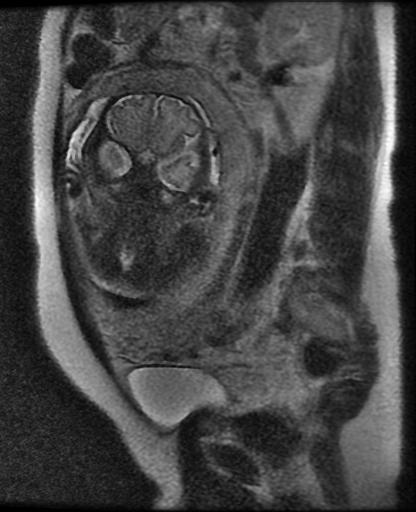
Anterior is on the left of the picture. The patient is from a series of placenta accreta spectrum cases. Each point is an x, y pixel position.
MRI of the pelvis in pregnancy, sagittal plane, single-shot fast spin echo.
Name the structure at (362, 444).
Subcutaneous fat.
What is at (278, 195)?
Iliopsoas muscle.
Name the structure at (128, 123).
Fetal brain.
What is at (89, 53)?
Maternal bowel.
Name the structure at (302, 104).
Maternal kidney.